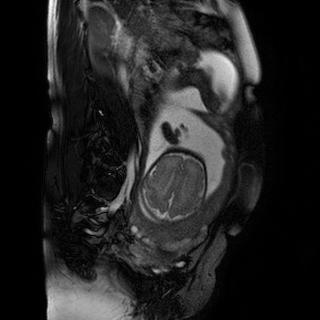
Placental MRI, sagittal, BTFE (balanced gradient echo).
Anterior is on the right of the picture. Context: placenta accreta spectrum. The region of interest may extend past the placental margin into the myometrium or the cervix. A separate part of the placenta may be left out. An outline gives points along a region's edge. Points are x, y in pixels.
From top to bottom the region of interest for placenta accreta covers roughly 40% of the picture. It takes up about 4% of the picture's area.
Position of the region of interest for placenta accreta: outline 226,146 221,152 226,161 223,179 204,206 190,219 167,227 152,222 141,215 135,199 130,227 136,239 130,247 134,251 129,258 135,265 165,265 206,237 207,225 229,193 235,173 232,152.